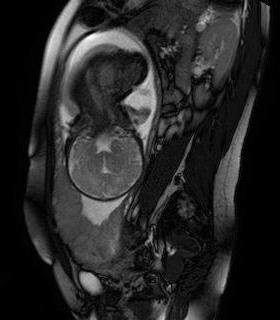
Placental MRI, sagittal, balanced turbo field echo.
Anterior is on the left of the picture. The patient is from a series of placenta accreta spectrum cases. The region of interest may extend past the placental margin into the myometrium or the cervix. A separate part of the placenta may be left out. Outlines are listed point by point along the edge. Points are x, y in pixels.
{"placental region of interest": "outline 60,160 65,167 69,185 78,193 79,214 85,221 91,225 102,225 124,204 121,248 129,268 114,275 85,268 60,240 52,203 52,186"}
From top to bottom the region covers roughly 35% of the picture.